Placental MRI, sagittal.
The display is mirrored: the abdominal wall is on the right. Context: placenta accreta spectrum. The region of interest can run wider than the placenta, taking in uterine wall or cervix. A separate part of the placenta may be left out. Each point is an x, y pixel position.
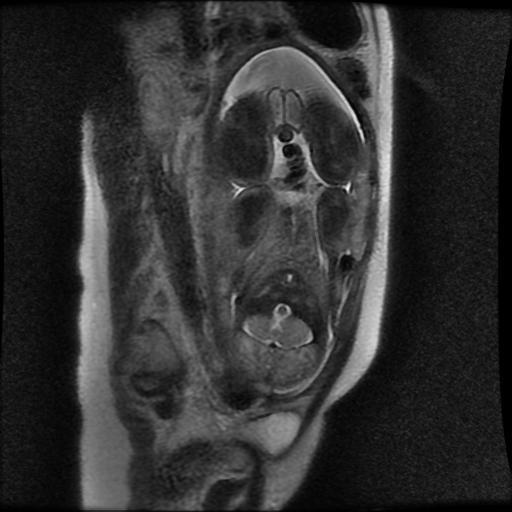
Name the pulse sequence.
Single-shot turbo spin echo (ssh-TSE).
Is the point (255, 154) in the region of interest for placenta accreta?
No, it lies outside the region.
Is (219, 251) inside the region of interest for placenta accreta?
Yes, it lies within the region.